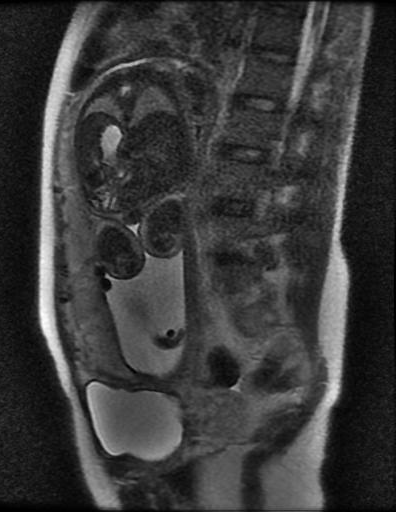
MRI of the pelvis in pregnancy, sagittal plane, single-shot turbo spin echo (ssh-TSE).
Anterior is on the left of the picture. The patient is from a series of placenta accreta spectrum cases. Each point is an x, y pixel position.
Fetal trunk: (111, 138) and (140, 188).
Amniotic fluid: (162, 294).
Myometrium: (118, 364).
Rectum or sigmoid colon: (224, 372).
Maternal bladder: (127, 432).
Gluteal muscle: (297, 479).